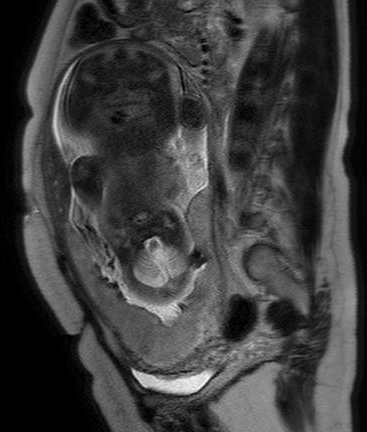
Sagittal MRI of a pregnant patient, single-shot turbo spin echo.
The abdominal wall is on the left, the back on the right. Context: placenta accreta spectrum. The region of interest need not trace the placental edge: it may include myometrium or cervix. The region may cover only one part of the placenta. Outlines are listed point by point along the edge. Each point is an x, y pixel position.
From top to bottom the placenta accreta region of interest covers roughly 45% of the picture.
Position of the placenta accreta region of interest: outline 206,188 212,188 214,251 223,284 216,319 224,353 215,369 161,376 133,362 86,296 67,254 61,219 62,216 87,248 92,266 125,303 154,316 162,327 170,327 191,301 194,280 207,263 197,250 187,214 190,201.